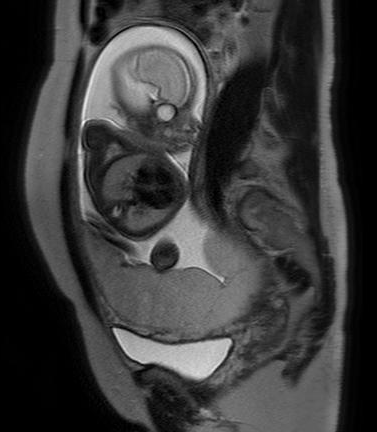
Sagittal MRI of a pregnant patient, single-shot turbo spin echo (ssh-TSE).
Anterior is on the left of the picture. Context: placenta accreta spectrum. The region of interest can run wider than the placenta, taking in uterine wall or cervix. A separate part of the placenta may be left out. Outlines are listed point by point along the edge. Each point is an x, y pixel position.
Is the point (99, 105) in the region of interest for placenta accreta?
No.
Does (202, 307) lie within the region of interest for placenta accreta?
Yes, it is inside.
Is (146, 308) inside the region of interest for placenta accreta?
Yes.
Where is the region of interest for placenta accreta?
Region of interest for placenta accreta: outline (83, 221) (126, 264) (162, 273) (195, 269) (220, 285) (225, 280) (207, 264) (206, 237) (216, 231) (245, 240) (260, 252) (269, 283) (284, 300) (278, 344) (261, 347) (235, 335) (170, 343) (110, 321) (81, 250).